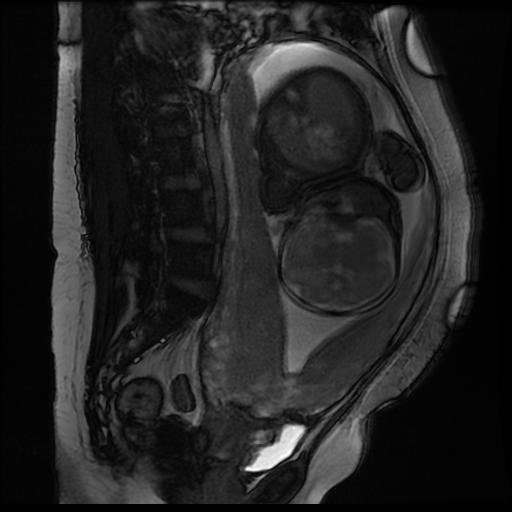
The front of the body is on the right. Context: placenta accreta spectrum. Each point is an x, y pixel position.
MRI of the pelvis in pregnancy, sagittal plane, balanced steady-state free precession.
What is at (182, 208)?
Maternal vertebral body.
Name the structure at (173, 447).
Rectum or sigmoid colon.
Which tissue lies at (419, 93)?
Subcutaneous fat.
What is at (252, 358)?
Placenta.